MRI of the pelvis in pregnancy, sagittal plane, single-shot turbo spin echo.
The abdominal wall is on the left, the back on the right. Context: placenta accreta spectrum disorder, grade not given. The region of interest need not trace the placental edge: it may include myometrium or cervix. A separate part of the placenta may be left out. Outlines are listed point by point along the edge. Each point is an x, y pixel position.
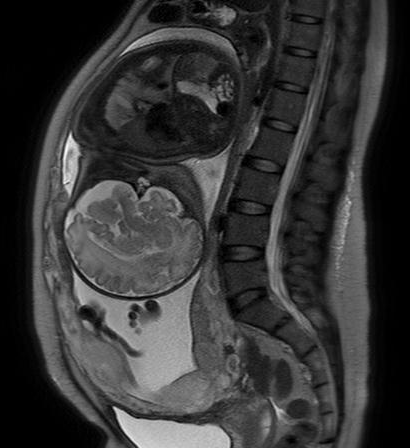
{"placental region of interest": "outline 63,189 60,239 79,324 88,335 115,351 125,390 138,399 155,403 172,383 200,368 194,346 194,296 209,264 226,313 243,338 241,390 269,403 268,437 248,441 221,424 135,416 87,379 66,345 44,273 45,222 55,190"}
The region takes up about 8% of the picture's area. From top to bottom the region covers roughly 55% of the picture.